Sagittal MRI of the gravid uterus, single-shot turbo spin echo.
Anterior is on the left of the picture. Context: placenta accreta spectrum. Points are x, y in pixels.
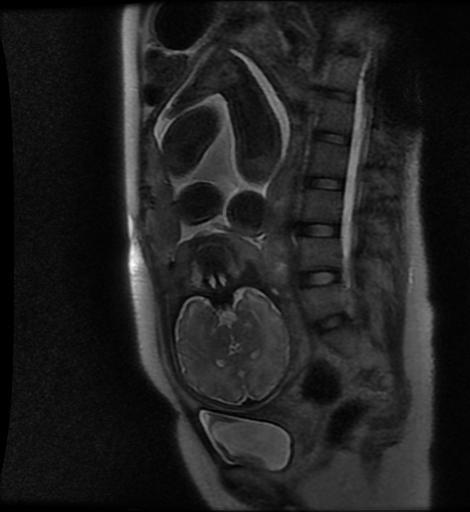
Position of the maternal bowel: (177, 33).
Position of the fetal limb: (190, 135).
Position of the fetal brain: (275, 338), (193, 345) and (238, 388).
Position of the rectum or sigmoid colon: (342, 420).
Position of the maternal bladder: (266, 443).